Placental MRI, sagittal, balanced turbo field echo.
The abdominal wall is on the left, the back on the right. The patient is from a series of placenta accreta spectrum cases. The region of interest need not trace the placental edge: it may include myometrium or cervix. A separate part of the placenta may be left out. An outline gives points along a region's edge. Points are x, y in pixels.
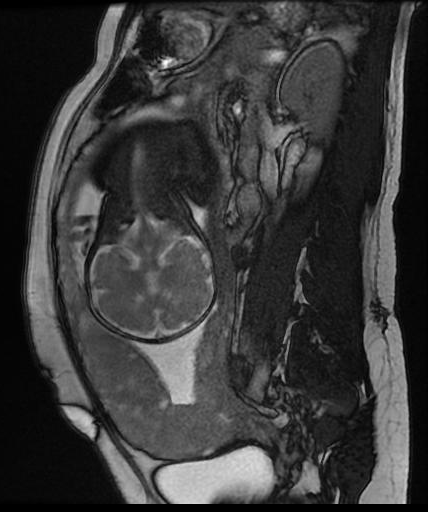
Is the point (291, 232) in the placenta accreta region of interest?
No.
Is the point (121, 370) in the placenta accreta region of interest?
Yes, it is inside.
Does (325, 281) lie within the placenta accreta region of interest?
No.
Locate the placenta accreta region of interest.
Placenta accreta region of interest: outline 77,288 99,328 144,358 174,404 195,402 202,353 218,332 230,334 229,386 263,417 265,440 175,461 131,447 98,401 75,345.